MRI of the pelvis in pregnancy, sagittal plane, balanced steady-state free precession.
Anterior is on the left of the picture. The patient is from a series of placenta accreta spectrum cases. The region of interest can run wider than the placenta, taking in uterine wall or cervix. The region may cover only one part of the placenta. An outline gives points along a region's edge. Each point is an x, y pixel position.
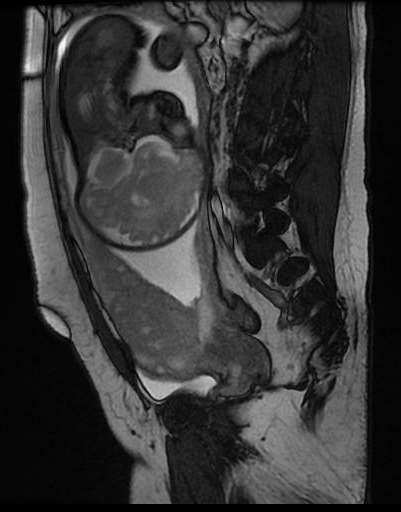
Region of interest for placenta accreta: outline (77, 220) (144, 283) (189, 308) (202, 302) (198, 249) (204, 228) (213, 258) (215, 295) (228, 319) (262, 344) (265, 362) (259, 379) (229, 382) (199, 373) (171, 381) (154, 379) (138, 370) (89, 275) (83, 248) (76, 239).
The region spans about 30% of the picture's height. It takes up about 7% of the picture's area.